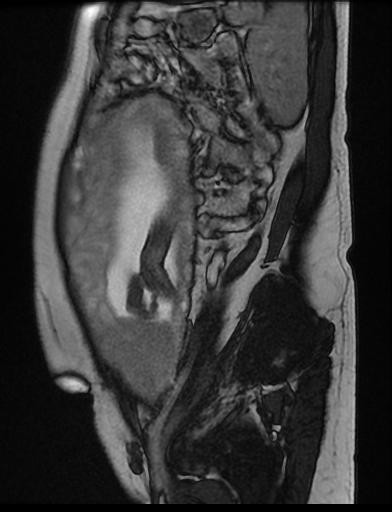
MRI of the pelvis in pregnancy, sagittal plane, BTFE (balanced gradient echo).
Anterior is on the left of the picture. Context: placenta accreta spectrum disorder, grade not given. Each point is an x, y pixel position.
Paraspinal muscle: (305, 187).
Subcutaneous fat: (328, 290) and (60, 316).
Placenta: (132, 348).
Hip bone: (254, 364).
Gluteal muscle: (307, 403).